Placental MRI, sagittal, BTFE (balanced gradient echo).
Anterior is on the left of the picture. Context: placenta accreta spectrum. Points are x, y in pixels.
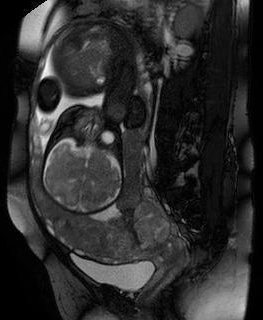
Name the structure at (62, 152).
Fetal brain.
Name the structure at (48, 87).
Fetal limb.
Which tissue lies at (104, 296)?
Pubic bone.
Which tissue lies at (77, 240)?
Placenta.
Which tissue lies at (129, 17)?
Maternal bowel.